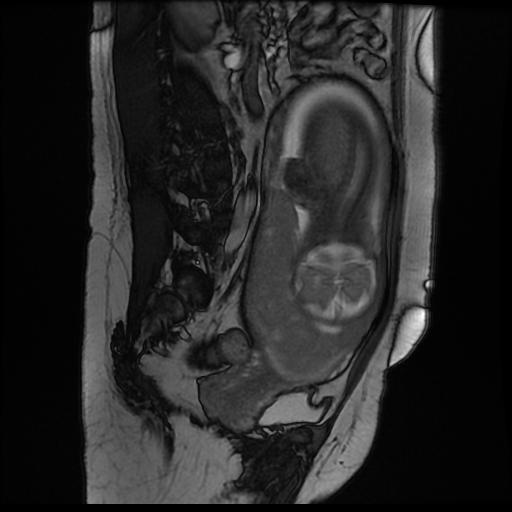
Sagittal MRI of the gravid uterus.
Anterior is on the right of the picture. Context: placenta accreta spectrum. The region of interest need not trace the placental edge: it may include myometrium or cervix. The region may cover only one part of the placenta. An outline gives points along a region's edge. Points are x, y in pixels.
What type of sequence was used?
Balanced SSFP.
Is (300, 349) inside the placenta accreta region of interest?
Yes.
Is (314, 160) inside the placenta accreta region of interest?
No, it lies outside the region.
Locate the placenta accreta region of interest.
Placenta accreta region of interest: outline (262, 184) (242, 307) (252, 334) (249, 352) (242, 365) (197, 378) (201, 400) (215, 418) (236, 433) (250, 429) (277, 396) (332, 379) (347, 366) (378, 308) (380, 294) (381, 275) (373, 310) (340, 332) (327, 334) (308, 321) (291, 302) (286, 284) (298, 228) (293, 211) (283, 194).